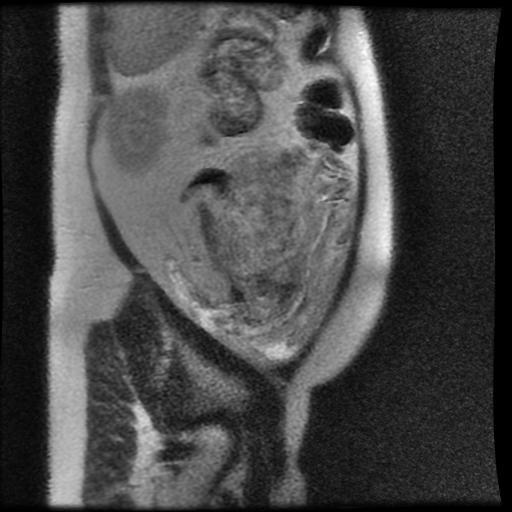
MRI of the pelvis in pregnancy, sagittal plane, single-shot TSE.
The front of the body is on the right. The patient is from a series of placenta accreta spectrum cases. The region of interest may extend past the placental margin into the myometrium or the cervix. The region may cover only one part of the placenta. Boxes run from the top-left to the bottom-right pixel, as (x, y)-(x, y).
The placental region of interest takes up about 5% of the picture's area. At its thickest the region measures about 60% of its long extent.
{"placental region of interest": "box (206, 160)-(332, 329)"}